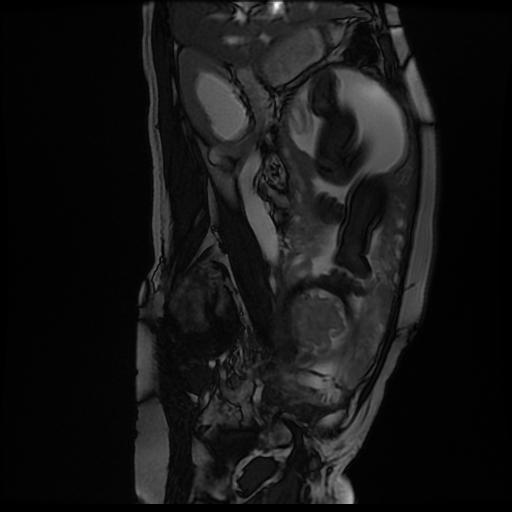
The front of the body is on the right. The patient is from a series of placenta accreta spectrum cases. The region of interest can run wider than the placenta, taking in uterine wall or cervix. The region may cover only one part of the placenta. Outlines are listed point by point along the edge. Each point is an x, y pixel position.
Sagittal MRI of the gravid uterus, balanced steady-state free precession.
The region of interest for placenta accreta spans about 30% of the picture's height. It takes up about 3% of the picture's area.
Position of the region of interest for placenta accreta: outline 311,249 290,265 277,292 275,384 305,408 343,409 371,368 379,349 391,309 393,283 390,272 379,271 372,278 366,291 358,333 336,375 326,378 301,370 282,341 280,299 295,278 309,267.